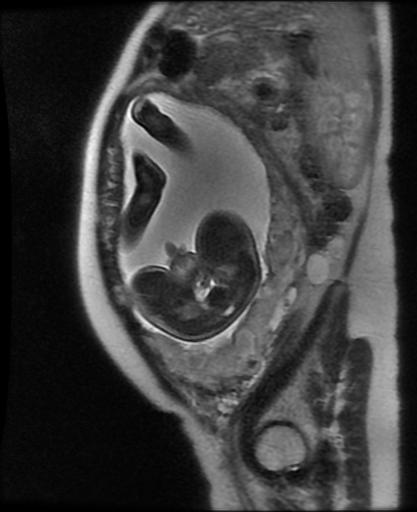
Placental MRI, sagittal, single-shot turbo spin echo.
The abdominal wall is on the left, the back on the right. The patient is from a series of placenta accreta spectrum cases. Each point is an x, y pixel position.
Maternal liver: (342, 51).
Amniotic fluid: (159, 231).
Fetal trunk: (222, 241), (239, 287) and (164, 296).
Subcutaneous fat: (381, 403).